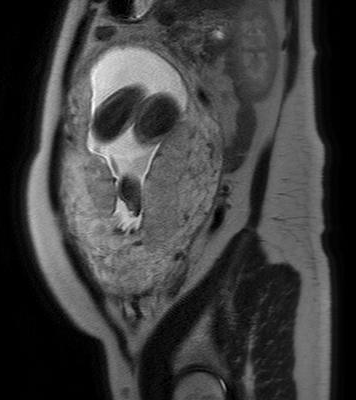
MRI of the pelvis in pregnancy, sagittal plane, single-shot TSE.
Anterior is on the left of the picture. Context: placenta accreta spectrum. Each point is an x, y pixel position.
Position of the maternal kidney: (254, 32).
Position of the maternal bowel: (201, 59) and (245, 121).
Position of the amniotic fluid: (119, 67).
Position of the hip bone: (243, 256).
Position of the placenta: (138, 272).
Position of the gluteal muscle: (247, 303).
Position of the subcutaneous fat: (308, 333).